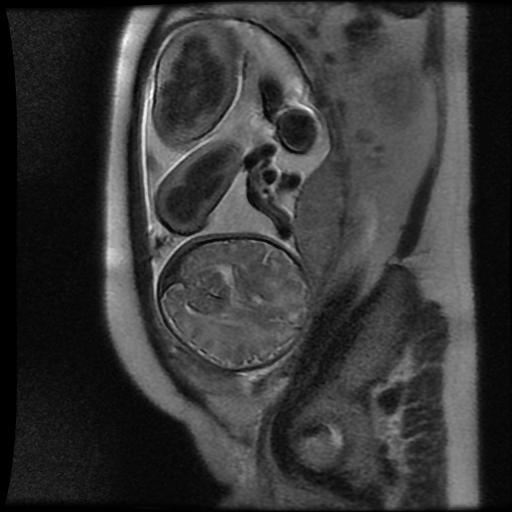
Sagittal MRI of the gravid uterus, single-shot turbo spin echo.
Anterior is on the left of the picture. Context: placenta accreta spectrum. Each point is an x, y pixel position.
Maternal bowel: (354, 88).
Fetal limb: (183, 203).
Myometrium: (315, 247).
Fetal brain: (282, 271) and (232, 336).
Hip or thigh muscle: (270, 479).